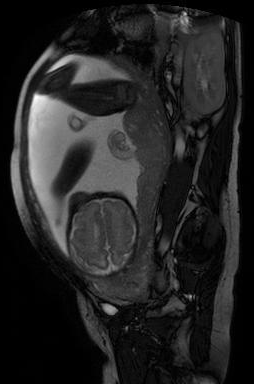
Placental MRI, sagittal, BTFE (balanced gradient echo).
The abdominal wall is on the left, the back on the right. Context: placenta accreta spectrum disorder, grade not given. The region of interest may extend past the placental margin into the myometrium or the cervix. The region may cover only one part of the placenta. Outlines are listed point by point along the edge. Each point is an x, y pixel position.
- The placenta accreta region of interest takes up about 7% of the picture's area.
Position of the placenta accreta region of interest: outline 148,81 165,109 173,145 157,206 147,301 121,307 88,292 84,278 112,276 136,261 142,170 139,145 128,134 123,118 141,99.